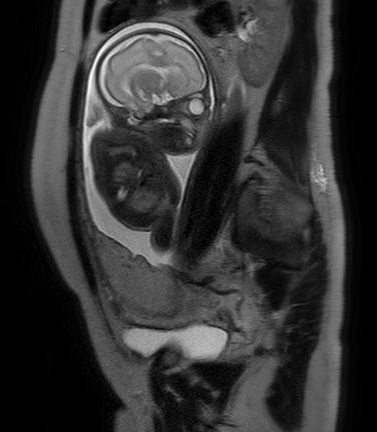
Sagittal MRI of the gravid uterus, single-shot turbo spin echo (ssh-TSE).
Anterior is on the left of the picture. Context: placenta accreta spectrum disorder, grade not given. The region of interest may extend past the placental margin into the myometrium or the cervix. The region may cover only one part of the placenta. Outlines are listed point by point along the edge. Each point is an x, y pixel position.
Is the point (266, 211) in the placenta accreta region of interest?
No, it is outside.
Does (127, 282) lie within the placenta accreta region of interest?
Yes.
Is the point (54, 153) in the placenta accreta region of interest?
No, it lies outside the region.
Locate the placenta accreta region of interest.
Placenta accreta region of interest: outline 96,229 106,238 126,246 132,252 131,261 138,255 154,269 172,271 182,295 178,322 156,327 138,324 121,313 96,262 92,237.